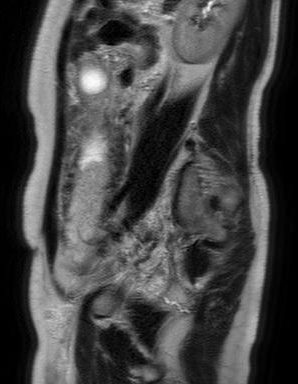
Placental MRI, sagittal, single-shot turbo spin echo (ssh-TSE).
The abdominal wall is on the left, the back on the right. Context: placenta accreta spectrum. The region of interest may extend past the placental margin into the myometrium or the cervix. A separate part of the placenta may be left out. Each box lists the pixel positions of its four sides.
Placenta accreta region of interest: box left=58, top=151, right=123, bottom=253.
- The region is at most about 50% as thick as it is long.